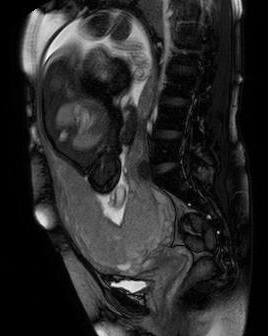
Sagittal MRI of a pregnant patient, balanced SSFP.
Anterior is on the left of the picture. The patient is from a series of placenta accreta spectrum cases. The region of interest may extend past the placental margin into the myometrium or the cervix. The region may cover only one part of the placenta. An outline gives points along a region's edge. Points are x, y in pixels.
The placenta accreta region of interest takes up about 13% of the picture's area. It spans about 65% of the picture's height.
Placenta accreta region of interest: outline (153, 70) (154, 92) (144, 122) (151, 182) (174, 202) (171, 245) (185, 246) (192, 256) (183, 278) (173, 282) (106, 275) (96, 270) (65, 231) (41, 142) (41, 134) (47, 149) (94, 196) (102, 217) (122, 224) (130, 191) (125, 166) (139, 127) (142, 95).